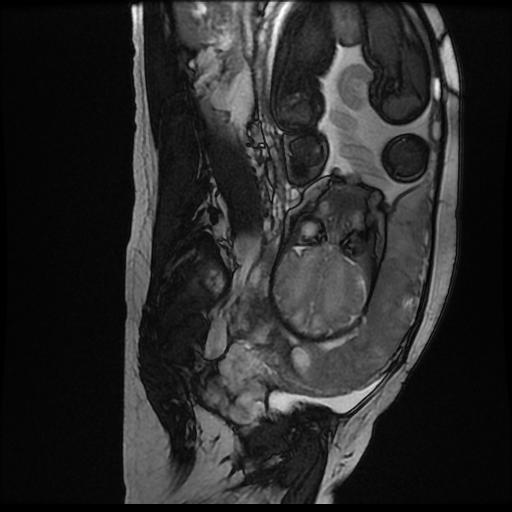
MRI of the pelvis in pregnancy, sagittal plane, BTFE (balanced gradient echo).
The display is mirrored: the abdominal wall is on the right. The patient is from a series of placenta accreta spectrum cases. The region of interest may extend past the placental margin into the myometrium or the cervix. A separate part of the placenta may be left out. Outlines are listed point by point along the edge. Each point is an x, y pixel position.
Placenta accreta region of interest: outline 422,185 405,191 393,208 387,257 362,332 328,350 295,341 277,321 267,293 274,237 264,245 228,325 233,339 224,362 242,383 331,398 370,385 391,364 412,327 429,252 431,196.
The region spans about 40% of the picture's height.